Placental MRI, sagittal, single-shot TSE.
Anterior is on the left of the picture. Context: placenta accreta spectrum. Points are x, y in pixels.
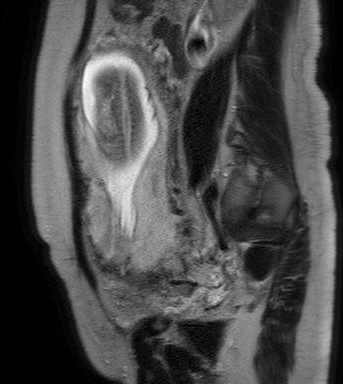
Subcutaneous fat: (67, 27), (305, 143) and (309, 359).
Paraspinal muscle: (261, 85).
Iliopsoas muscle: (200, 138).
Hip bone: (275, 189).
Placenta: (146, 211) and (155, 245).
Hip or thigh muscle: (203, 338).